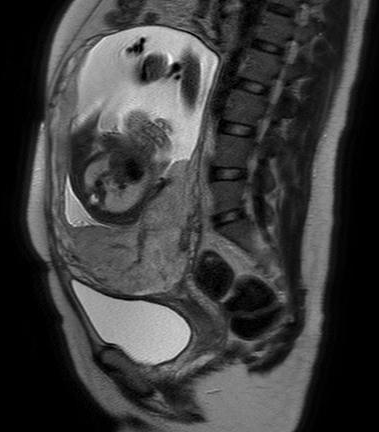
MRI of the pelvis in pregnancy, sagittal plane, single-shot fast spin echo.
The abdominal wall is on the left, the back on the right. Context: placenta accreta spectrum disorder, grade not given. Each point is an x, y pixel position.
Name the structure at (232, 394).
Subcutaneous fat.
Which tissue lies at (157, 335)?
Maternal bladder.
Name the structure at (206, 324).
Cervix.
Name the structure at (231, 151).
Maternal vertebral body.
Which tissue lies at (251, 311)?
Rectum or sigmoid colon.